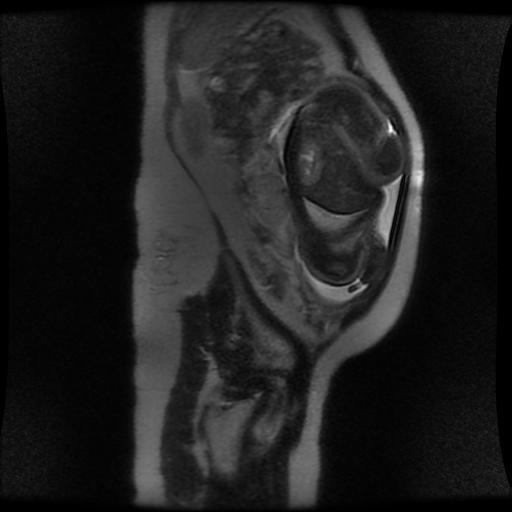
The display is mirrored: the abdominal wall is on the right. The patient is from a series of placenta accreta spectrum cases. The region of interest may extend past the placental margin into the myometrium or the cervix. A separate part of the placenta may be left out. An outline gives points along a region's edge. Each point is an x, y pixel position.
Placental MRI, sagittal, single-shot fast spin echo.
- The region of interest for placenta accreta fills about 1% of the picture.
- At its thickest the region measures about 30% of its long extent.
Position of the region of interest for placenta accreta: outline 261,132 244,169 248,197 256,225 272,247 287,256 294,251 294,229 277,153.